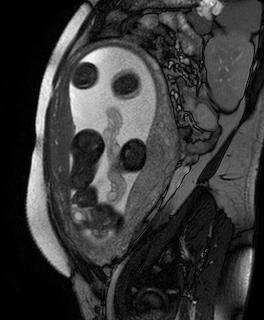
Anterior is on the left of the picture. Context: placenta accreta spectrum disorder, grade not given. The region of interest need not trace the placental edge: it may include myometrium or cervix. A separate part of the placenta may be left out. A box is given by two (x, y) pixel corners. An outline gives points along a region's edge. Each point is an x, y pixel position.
Placental MRI, sagittal, BTFE (balanced gradient echo), slices from one side toward the other.
Image 1: placental region of interest, outline (160, 124) (176, 126) (177, 130) (178, 151) (166, 187) (137, 228) (124, 253) (111, 264) (99, 265) (87, 257) (72, 237) (71, 223) (88, 240) (110, 242) (118, 234) (127, 214) (129, 195) (146, 161) (147, 145) (154, 125).
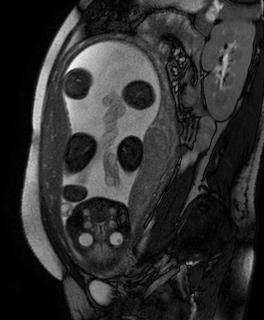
Image 2: region of interest, outline (166, 89) (175, 107) (178, 142) (176, 165) (131, 251) (133, 238) (129, 198) (142, 164) (145, 135) (159, 112).
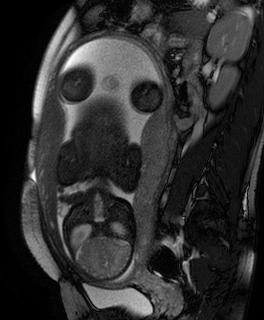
Image 3: region of interest, outline (168, 84) (175, 141) (168, 178) (159, 196) (146, 263) (148, 271) (164, 282) (175, 285) (176, 297) (163, 300) (136, 288) (131, 283) (130, 275) (135, 256) (137, 219) (134, 201) (143, 161) (143, 129) (162, 103).
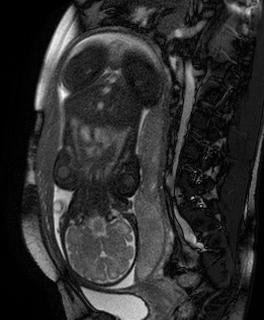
Image 4: region of interest, outline (167, 95) (163, 192) (174, 243) (158, 275) (183, 292) (165, 312) (139, 291) (135, 277) (141, 250) (136, 214) (136, 198) (143, 180) (141, 129) (148, 113).
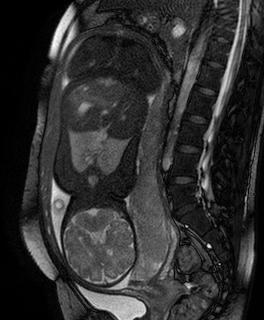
Image 5: region of interest, outline (166, 80) (172, 80) (175, 88) (167, 108) (161, 168) (167, 205) (178, 229) (167, 277) (183, 289) (182, 294) (157, 308) (128, 286) (139, 250) (129, 198) (139, 176) (143, 127).
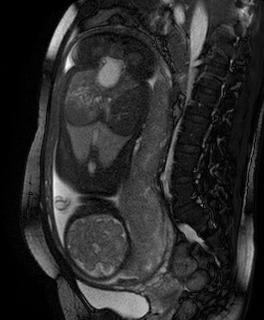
Image 6: region of interest, outline (163, 67) (170, 79) (169, 100) (173, 119) (168, 145) (158, 173) (173, 231) (166, 266) (179, 281) (180, 290) (176, 301) (168, 309) (156, 311) (142, 294) (133, 291) (138, 283) (137, 278) (124, 274) (123, 268) (134, 246) (132, 234) (118, 204) (142, 144) (152, 109) (154, 89).
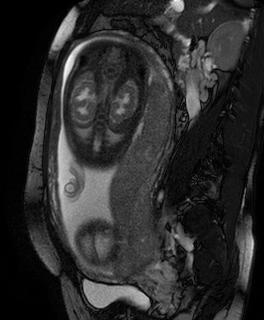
Image 7: region of interest, outline (161, 73) (172, 79) (174, 126) (173, 144) (155, 191) (153, 209) (164, 258) (177, 274) (176, 289) (172, 297) (166, 298) (152, 296) (118, 279) (115, 271) (128, 253) (129, 237) (110, 199) (113, 177) (144, 127) (153, 77).
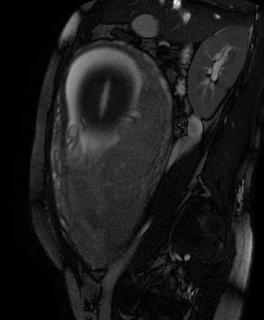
Image 8: region of interest, outline (127, 50) (148, 55) (162, 75) (169, 94) (171, 147) (126, 250) (113, 264) (100, 269) (77, 250) (63, 231) (55, 203) (50, 148) (54, 138) (64, 164) (91, 170) (119, 141) (125, 121) (139, 119) (144, 77) (137, 59).
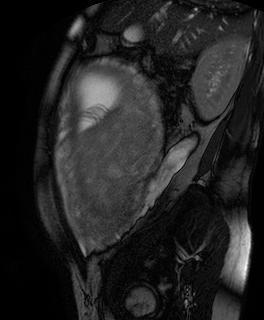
Image 9: region of interest, box (54, 58)-(163, 255).
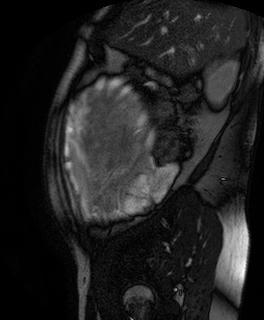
Image 10: region of interest, box (62, 76)-(153, 222).